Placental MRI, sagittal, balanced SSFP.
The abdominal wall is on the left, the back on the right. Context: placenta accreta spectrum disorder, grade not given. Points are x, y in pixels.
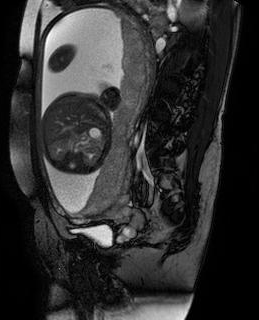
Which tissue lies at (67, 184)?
Amniotic fluid.
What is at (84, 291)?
Hip or thigh muscle.
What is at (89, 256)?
Pubic bone.
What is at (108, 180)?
Placenta.